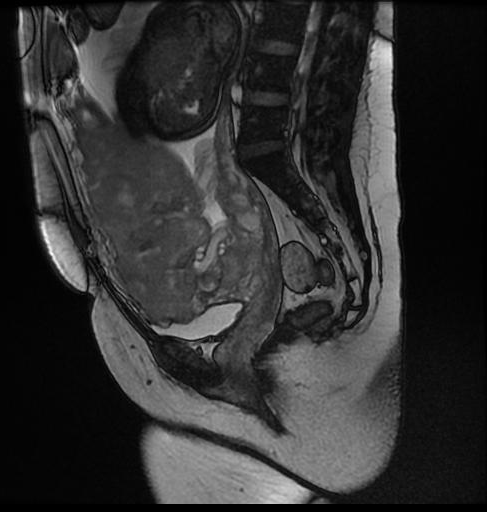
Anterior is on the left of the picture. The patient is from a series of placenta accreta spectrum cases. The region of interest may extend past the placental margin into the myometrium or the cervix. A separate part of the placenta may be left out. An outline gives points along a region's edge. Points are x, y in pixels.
Placental MRI, sagittal, balanced turbo field echo.
- From top to bottom the region of interest for placenta accreta covers roughly 45% of the picture.
- It takes up about 12% of the picture's area.
Region of interest for placenta accreta: outline 76,90 93,99 112,124 174,151 188,165 209,225 204,255 226,220 215,209 212,148 229,113 240,170 263,194 272,217 283,293 278,307 213,305 166,330 128,304 106,279 65,148 62,111.